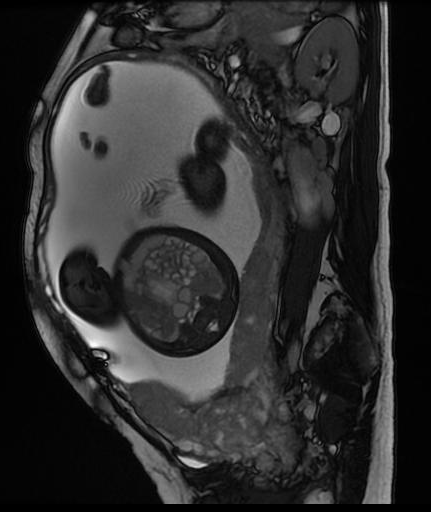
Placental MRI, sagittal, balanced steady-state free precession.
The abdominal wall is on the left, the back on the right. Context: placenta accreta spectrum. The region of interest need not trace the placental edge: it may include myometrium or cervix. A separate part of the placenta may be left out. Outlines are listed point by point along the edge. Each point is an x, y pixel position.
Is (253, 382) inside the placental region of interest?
Yes.
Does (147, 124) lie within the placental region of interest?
No, it lies outside the region.
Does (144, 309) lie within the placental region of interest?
No, it lies outside the region.
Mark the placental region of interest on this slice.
Placental region of interest: outline 240,123 263,150 285,198 282,261 272,322 281,394 295,425 294,457 283,474 254,468 248,461 201,463 184,457 130,404 129,384 141,380 166,385 179,393 186,405 213,399 223,388 240,290 264,222 258,170 241,140.